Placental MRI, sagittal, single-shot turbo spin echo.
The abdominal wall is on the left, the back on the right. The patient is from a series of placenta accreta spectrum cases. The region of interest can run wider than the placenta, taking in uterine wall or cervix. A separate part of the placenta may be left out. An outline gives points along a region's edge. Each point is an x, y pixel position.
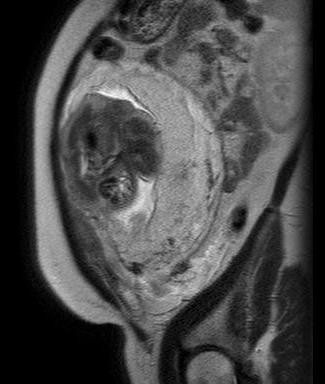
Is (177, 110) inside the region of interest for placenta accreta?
Yes.
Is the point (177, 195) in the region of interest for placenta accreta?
Yes, it is inside.
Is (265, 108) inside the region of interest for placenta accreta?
No, it lies outside the region.
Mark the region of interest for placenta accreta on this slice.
Region of interest for placenta accreta: outline 130,64 163,70 190,88 218,139 223,171 214,212 193,256 174,278 145,279 120,263 151,217 163,162 162,135 149,106 127,90 94,87 91,76.